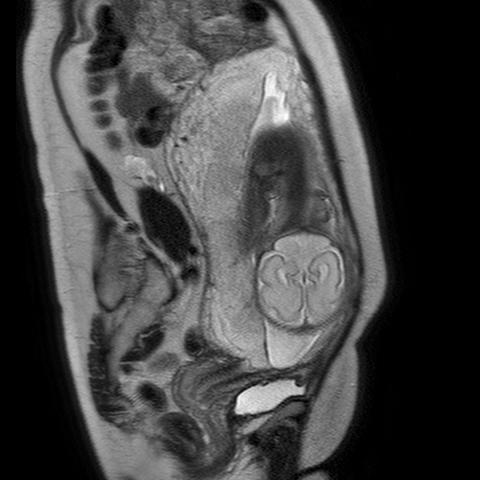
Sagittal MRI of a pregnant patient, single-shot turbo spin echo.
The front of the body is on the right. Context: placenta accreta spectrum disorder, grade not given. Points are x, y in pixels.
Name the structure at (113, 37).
Maternal bowel.
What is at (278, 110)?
Amniotic fluid.
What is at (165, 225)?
Rectum or sigmoid colon.
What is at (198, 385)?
Cervix.
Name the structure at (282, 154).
Fetal trunk.